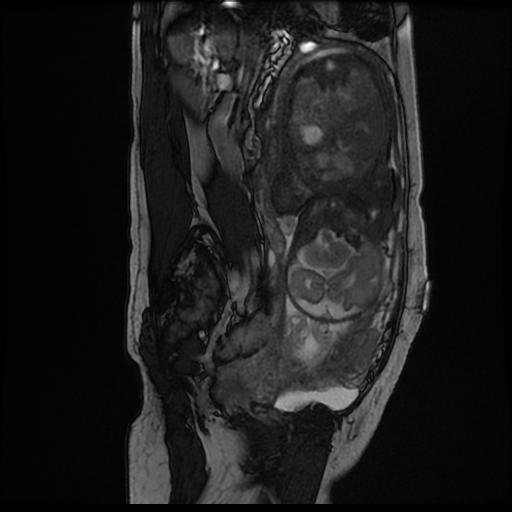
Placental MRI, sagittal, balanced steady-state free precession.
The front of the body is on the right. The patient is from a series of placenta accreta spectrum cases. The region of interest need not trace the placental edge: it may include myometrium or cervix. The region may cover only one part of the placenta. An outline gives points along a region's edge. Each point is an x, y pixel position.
Placental region of interest: outline (395, 276) (374, 304) (352, 321) (321, 362) (306, 366) (295, 356) (281, 335) (281, 325) (249, 356) (233, 365) (225, 377) (232, 391) (250, 399) (260, 399) (268, 398) (278, 390) (314, 390) (327, 385) (350, 387) (358, 384) (383, 354) (386, 321) (397, 299).
- From top to bottom the region covers roughly 25% of the picture.
- It fills about 3% of the picture.